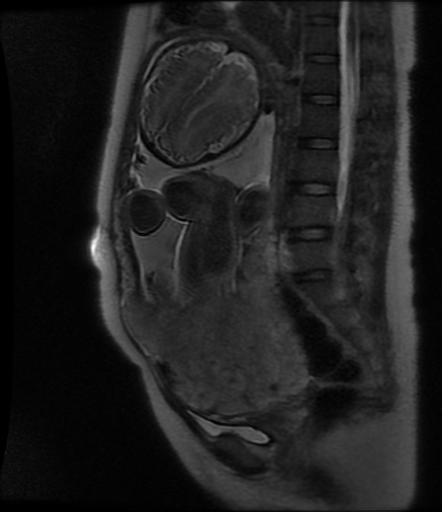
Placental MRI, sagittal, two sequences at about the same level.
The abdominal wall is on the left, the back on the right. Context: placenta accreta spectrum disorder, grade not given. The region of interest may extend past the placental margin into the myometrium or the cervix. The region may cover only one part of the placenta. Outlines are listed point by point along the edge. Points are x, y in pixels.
Image 1, single-shot turbo spin echo: region of interest for placenta accreta, outline (271, 220) (276, 285) (308, 375) (304, 393) (281, 414) (249, 425) (207, 418) (187, 406) (137, 345) (119, 320) (121, 302) (132, 295) (144, 305) (186, 307) (238, 297) (251, 241).
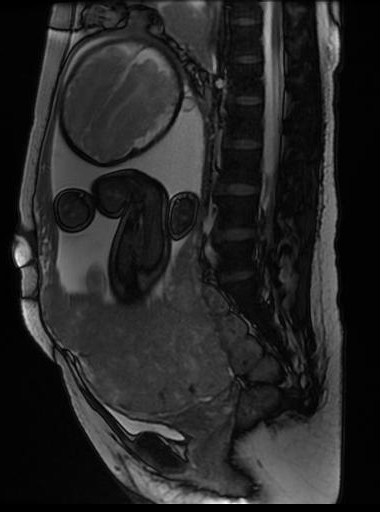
Image 2, balanced SSFP: region of interest, outline (202, 204) (199, 287) (238, 387) (232, 412) (207, 440) (112, 409) (56, 339) (41, 300) (58, 238) (55, 278) (62, 292) (116, 314) (151, 308) (173, 287) (178, 256).